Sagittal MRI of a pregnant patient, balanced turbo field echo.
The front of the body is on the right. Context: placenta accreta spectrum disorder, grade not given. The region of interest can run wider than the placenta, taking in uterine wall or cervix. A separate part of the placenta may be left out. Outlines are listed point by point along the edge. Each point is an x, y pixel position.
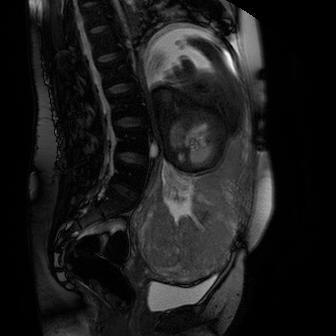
Position of the placental region of interest: outline 243,129 232,142 224,164 196,180 195,210 209,226 202,232 185,218 176,227 163,204 155,162 152,179 129,222 132,242 126,269 141,284 148,280 190,282 224,267 244,223 251,189 249,136.
The region takes up about 9% of the picture's area.